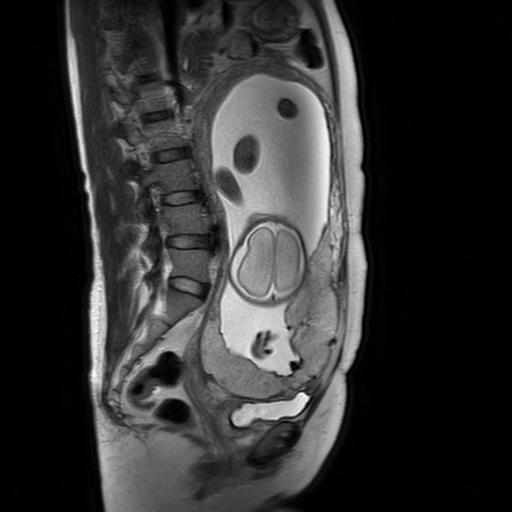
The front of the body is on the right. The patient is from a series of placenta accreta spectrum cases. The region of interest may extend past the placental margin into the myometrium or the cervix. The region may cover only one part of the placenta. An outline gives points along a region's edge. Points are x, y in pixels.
Sagittal MRI of the gravid uterus, single-shot fast spin echo.
Position of the region of interest for placenta accreta: outline 341,210 325,230 286,317 301,360 295,371 282,378 253,370 251,362 227,349 217,304 225,266 205,310 202,330 188,351 192,390 208,412 224,411 243,401 287,399 326,362 338,321 344,234.
- The region fills about 4% of the picture.
- It spans about 40% of the picture's height.